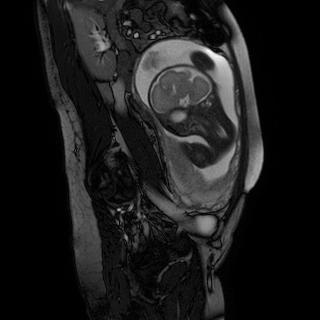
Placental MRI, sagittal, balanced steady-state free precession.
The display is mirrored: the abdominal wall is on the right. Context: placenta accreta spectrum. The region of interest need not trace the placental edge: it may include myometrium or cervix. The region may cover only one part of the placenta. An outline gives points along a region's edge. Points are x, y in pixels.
Position of the placenta accreta region of interest: outline 158,128 166,175 177,204 198,213 223,207 232,191 237,168 236,158 225,174 214,181 206,182.
- From top to bottom the region covers roughly 25% of the picture.
- It fills about 3% of the picture.